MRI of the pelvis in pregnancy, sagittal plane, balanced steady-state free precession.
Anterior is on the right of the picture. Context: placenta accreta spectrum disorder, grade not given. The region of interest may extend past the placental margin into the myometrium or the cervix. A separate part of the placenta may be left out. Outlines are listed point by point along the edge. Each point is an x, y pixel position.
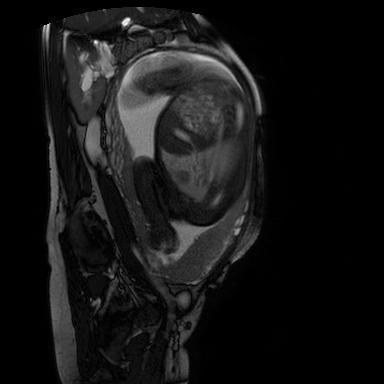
Region of interest for placenta accreta: outline 103,114 110,165 128,207 147,267 154,279 160,281 196,282 221,257 241,224 246,195 217,223 194,239 183,260 169,266 161,264 146,242 146,226 132,190 130,151 115,121.
- The region fills about 4% of the picture.